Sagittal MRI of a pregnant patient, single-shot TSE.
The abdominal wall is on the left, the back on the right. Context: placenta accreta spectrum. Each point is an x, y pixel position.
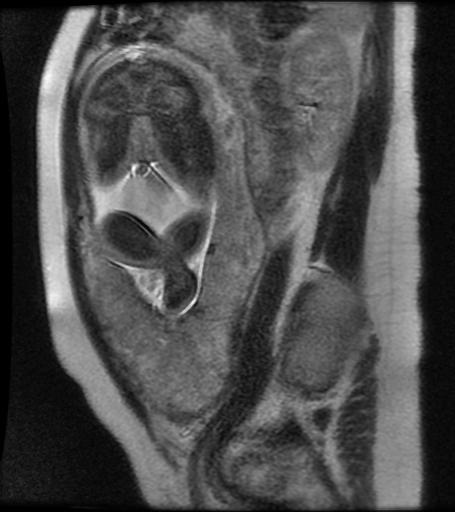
{"maternal bowel": "(255, 49) and (273, 193)", "maternal kidney": "(325, 75)", "fetal trunk": "(184, 142)", "subcutaneous fat": "(389, 233) and (395, 462)", "fetal limb": "(131, 236)", "placenta": "(179, 335)", "iliopsoas muscle": "(257, 365)"}